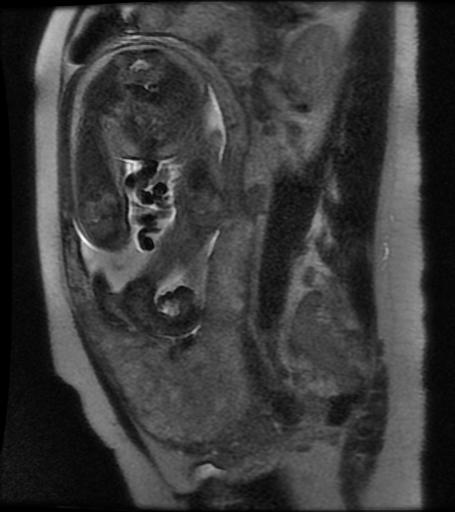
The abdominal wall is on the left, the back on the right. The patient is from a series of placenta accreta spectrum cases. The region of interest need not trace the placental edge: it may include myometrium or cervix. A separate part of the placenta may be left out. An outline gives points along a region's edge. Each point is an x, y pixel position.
Sagittal MRI of a pregnant patient, single-shot TSE.
From top to bottom the placental region of interest covers roughly 60% of the picture. It takes up about 10% of the picture's area.
Placental region of interest: outline 232,145 242,151 242,182 253,229 245,355 257,392 273,405 276,428 271,446 240,457 215,459 146,432 96,352 80,317 66,254 73,233 82,255 91,309 117,335 180,342 197,334 203,325 210,259 226,210 222,162 226,148.